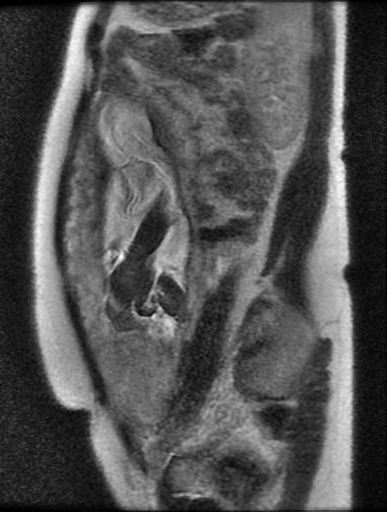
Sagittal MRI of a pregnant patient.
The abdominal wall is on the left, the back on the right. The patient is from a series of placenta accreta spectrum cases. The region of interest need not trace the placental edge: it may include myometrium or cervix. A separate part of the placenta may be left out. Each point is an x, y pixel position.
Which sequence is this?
Single-shot TSE.
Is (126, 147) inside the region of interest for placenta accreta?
No.
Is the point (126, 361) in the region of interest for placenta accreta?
Yes, it is inside.
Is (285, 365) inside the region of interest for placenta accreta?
No.